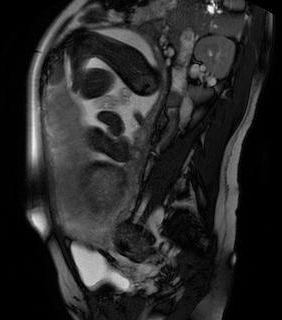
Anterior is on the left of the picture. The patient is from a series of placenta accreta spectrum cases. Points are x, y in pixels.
Sagittal MRI of a pregnant patient, balanced SSFP.
Fetal limb: (124, 59).
Placenta: (64, 186).
Maternal bladder: (93, 269).
Pubic bone: (103, 299).